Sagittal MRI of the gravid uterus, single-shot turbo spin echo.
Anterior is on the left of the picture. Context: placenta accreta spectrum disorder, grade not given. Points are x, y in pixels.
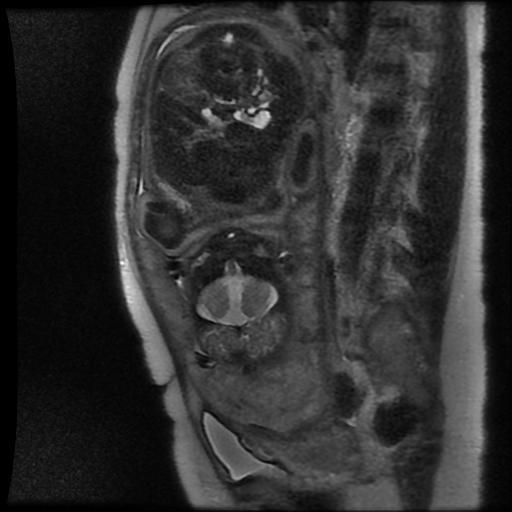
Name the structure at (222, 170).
Fetal trunk.
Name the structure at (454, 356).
Subcutaneous fat.
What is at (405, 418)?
Rectum or sigmoid colon.
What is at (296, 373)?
Placenta.